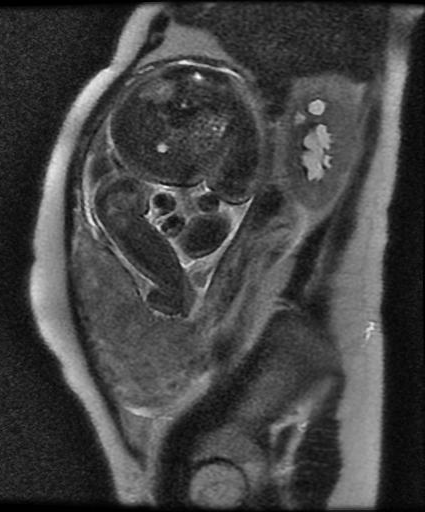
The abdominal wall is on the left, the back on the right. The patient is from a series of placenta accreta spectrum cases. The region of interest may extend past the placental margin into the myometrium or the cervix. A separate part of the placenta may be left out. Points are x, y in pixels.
Sagittal MRI of a pregnant patient, single-shot turbo spin echo.
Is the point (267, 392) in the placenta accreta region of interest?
No, it lies outside the region.
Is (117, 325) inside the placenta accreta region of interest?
Yes, it lies within the region.
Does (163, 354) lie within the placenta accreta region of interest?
Yes.